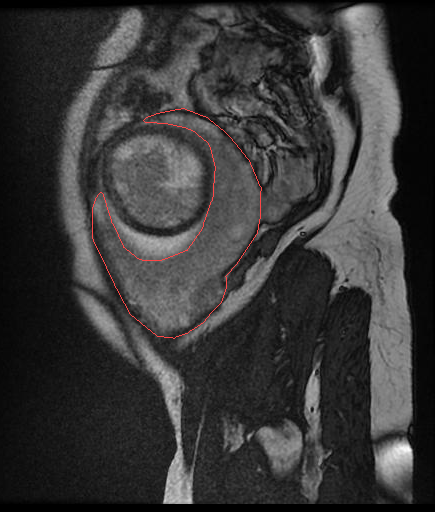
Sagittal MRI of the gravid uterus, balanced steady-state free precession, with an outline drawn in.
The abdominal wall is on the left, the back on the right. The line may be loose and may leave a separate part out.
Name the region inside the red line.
The region of interest for placenta accreta. It spans about 45% of the picture's height.